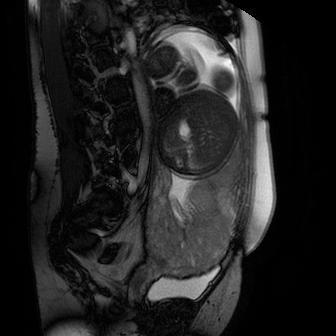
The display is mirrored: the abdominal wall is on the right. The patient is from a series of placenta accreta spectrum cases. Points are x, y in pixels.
MRI of the pelvis in pregnancy, sagittal plane, balanced steady-state free precession.
Maternal bowel: (217, 22).
Fetal brain: (215, 126).
Subcutaneous fat: (260, 190).
Pubic bone: (167, 316).